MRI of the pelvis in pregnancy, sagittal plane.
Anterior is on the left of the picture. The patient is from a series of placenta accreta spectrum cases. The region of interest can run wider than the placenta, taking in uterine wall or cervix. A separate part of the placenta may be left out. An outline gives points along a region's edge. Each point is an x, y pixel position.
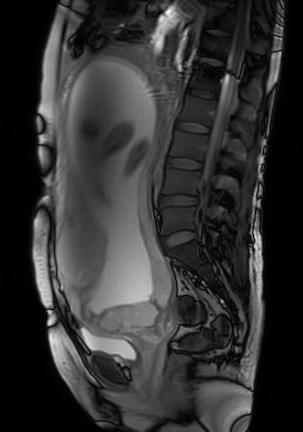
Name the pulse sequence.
Balanced SSFP.
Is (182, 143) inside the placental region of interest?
No, it lies outside the region.
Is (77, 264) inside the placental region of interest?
Yes.
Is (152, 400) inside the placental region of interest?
No, it is outside.
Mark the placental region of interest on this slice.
Placental region of interest: outline 71,166 77,185 104,233 103,258 78,299 83,307 92,311 101,311 120,304 146,305 154,299 152,257 143,235 139,210 144,172 145,174 149,188 151,224 174,275 178,320 178,325 173,330 150,345 120,336 102,335 88,328 77,318 66,294 60,289 54,239 65,201 65,181.